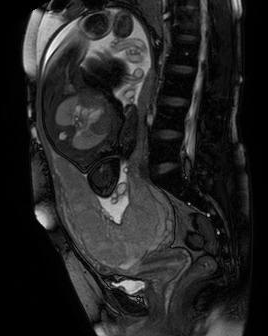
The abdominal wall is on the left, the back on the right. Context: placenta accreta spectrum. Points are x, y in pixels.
Sagittal MRI of a pregnant patient, balanced turbo field echo.
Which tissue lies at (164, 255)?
Cervix.
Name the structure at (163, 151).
Maternal vertebral body.
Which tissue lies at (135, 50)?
Umbilical cord.
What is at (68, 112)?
Fetal trunk.
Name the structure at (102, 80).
Fetal limb.